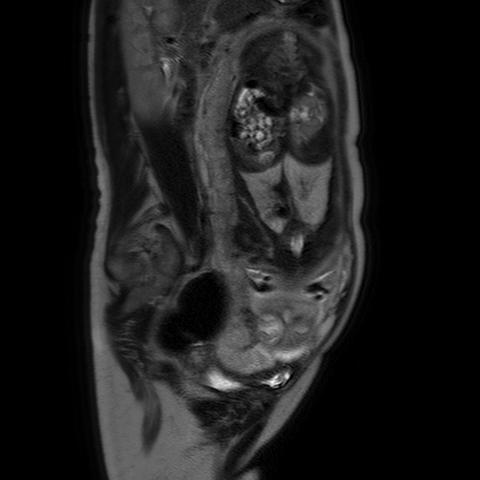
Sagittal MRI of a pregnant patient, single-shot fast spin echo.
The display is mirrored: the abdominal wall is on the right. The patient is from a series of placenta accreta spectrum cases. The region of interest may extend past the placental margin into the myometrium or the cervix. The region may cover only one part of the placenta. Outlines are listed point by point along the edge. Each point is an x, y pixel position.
Placental region of interest: outline 223,50 203,84 196,135 199,162 211,207 212,247 217,263 227,276 232,299 218,358 229,375 244,380 266,372 272,366 254,358 253,314 233,245 234,194 226,164 221,118 232,83 232,69 230,55.
The region spans about 70% of the picture's height.